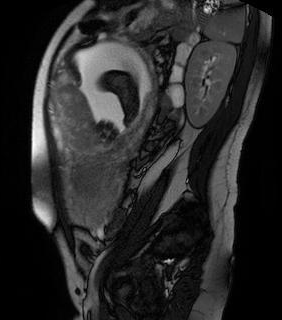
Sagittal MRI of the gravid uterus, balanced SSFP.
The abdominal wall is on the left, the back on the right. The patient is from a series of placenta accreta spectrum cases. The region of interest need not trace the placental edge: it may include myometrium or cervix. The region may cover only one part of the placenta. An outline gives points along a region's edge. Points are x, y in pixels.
Placenta accreta region of interest: outline 66,85 83,95 96,137 105,146 139,119 149,95 155,93 154,115 136,156 129,161 123,194 104,225 101,239 69,222 59,188 47,95.
- The region spans about 50% of the picture's height.